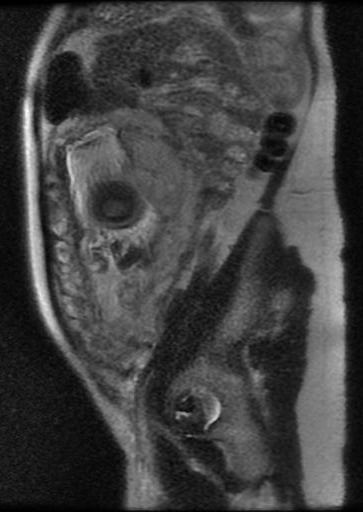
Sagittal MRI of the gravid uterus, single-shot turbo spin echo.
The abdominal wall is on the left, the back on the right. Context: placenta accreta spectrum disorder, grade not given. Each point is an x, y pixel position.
Position of the maternal bowel: (120, 77) and (66, 92).
Position of the iliopsoas muscle: (195, 314).
Position of the gluteal muscle: (282, 357) and (279, 433).